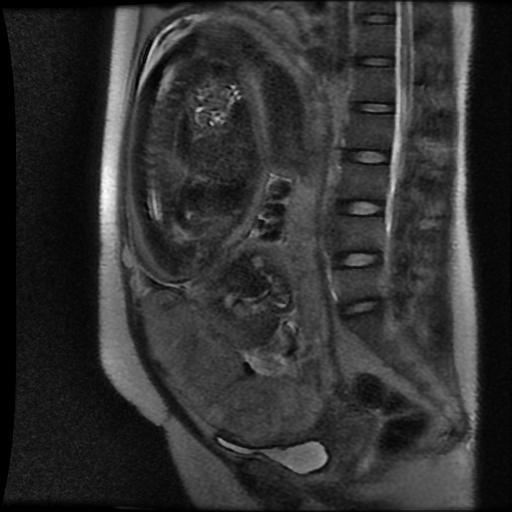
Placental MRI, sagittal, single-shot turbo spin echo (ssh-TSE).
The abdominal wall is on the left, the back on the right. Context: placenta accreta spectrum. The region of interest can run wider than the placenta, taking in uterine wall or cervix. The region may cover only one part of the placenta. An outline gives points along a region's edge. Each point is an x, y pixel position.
Position of the placenta accreta region of interest: outline 314,79 328,105 318,221 335,363 348,400 372,425 362,451 355,452 336,452 315,437 256,447 228,440 173,386 143,327 143,302 173,289 256,371 293,381 304,368 305,330 280,243 289,231 303,160 306,89.
The region takes up about 10% of the picture's area.